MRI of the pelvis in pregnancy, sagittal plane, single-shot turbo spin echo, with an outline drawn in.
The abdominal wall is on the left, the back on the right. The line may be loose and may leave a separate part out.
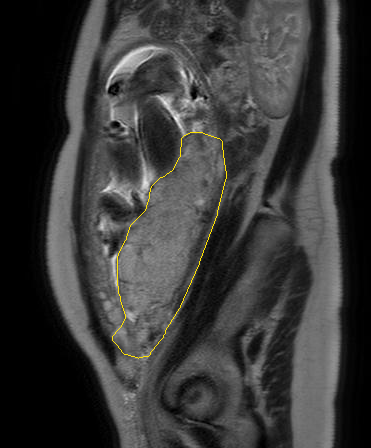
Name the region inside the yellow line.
The placental region of interest. It fills about 8% of the picture.